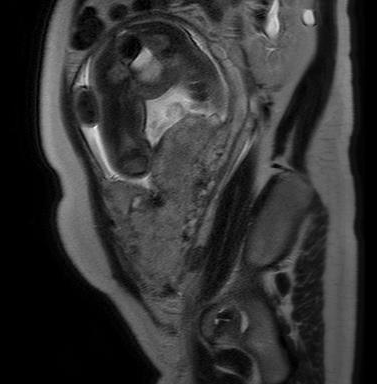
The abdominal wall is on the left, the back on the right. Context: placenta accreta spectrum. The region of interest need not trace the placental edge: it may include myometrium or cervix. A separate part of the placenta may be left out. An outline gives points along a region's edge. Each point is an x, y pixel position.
Placental MRI, sagittal.
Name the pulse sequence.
Single-shot turbo spin echo.
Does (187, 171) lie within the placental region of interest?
Yes.
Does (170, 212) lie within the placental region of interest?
Yes, it lies within the region.
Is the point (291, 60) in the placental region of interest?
No, it lies outside the region.
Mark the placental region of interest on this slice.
Placental region of interest: outline (189, 115) (215, 116) (232, 126) (236, 137) (176, 290) (171, 295) (154, 294) (135, 280) (117, 252) (99, 189) (105, 180) (116, 180) (151, 190) (159, 146) (167, 132).